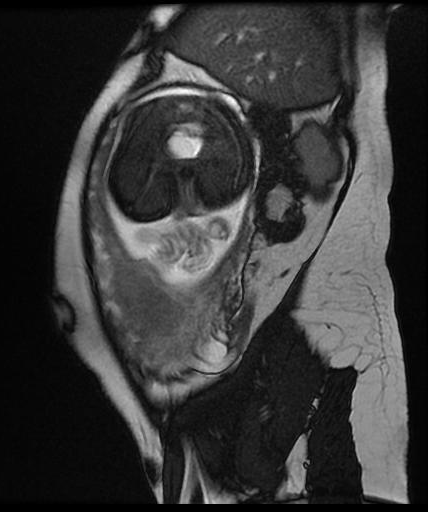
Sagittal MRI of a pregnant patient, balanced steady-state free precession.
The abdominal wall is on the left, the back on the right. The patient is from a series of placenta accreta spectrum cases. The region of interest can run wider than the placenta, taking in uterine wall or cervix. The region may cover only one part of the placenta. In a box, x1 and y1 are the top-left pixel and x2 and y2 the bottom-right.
The region of interest for placenta accreta is at most about 60% as thick as it is long.
Position of the region of interest for placenta accreta: box x1=104 y1=258 x2=214 y2=376.